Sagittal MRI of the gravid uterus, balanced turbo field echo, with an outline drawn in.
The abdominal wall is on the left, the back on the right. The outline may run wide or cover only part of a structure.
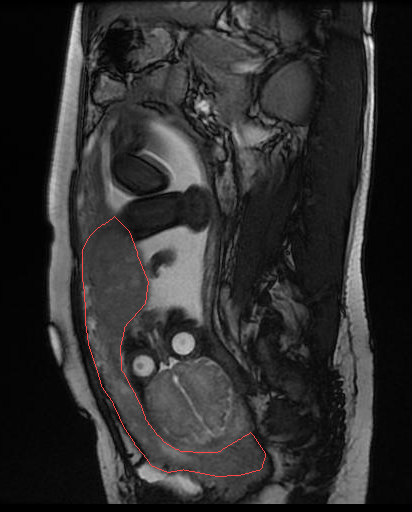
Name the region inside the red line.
The placental region of interest. It is at most about 20% as thick as it is long. It fills about 5% of the picture.